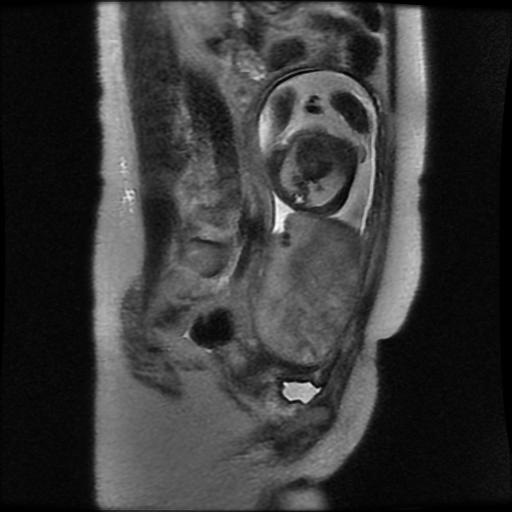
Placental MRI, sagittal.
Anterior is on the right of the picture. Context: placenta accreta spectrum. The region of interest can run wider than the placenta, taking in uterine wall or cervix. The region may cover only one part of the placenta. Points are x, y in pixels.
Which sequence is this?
Single-shot TSE.
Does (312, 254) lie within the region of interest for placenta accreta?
Yes, it lies within the region.
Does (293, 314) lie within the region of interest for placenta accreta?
Yes, it lies within the region.
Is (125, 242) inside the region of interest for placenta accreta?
No, it lies outside the region.